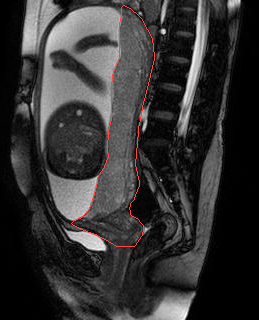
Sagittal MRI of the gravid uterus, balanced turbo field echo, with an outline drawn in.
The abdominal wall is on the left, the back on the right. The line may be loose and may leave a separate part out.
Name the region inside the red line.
The placenta accreta region of interest. It is at most about 15% as thick as it is long. It fills about 9% of the picture.